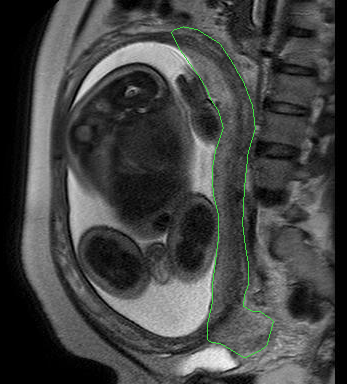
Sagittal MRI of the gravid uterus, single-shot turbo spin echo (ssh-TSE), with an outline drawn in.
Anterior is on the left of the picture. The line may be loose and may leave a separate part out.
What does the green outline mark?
The region of interest for placenta accreta. It fills about 8% of the picture. It is at most about 15% as thick as it is long.